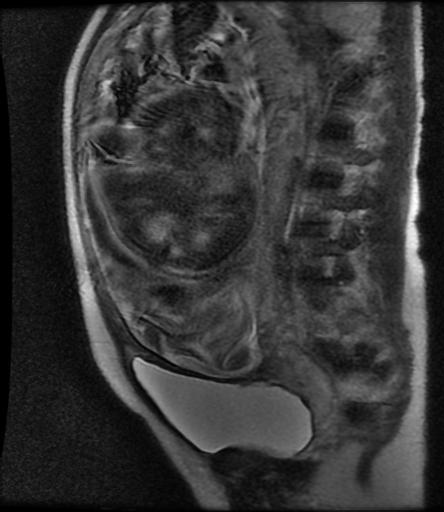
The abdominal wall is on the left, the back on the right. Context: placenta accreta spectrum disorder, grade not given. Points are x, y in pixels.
Sagittal MRI of a pregnant patient, single-shot TSE.
Position of the placenta: (279, 173).
Position of the maternal vertebral body: (311, 228).
Position of the cervix: (291, 381).
Position of the maternal bladder: (190, 396) and (262, 418).
Position of the pubic bone: (240, 471).